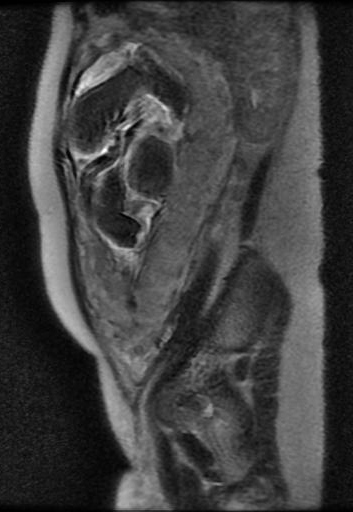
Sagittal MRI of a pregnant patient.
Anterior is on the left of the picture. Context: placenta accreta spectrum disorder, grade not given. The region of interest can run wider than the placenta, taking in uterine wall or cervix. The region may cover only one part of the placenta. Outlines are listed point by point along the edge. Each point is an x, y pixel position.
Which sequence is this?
Single-shot turbo spin echo.
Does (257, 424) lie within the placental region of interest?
No, it lies outside the region.
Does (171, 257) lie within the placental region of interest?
Yes.
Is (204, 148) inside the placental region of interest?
Yes, it lies within the region.
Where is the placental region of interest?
Placental region of interest: outline 179,35 211,50 231,79 235,133 183,293 162,338 141,351 95,320 79,280 74,214 100,237 120,281 132,285 178,187 177,146 191,115 189,86 140,41.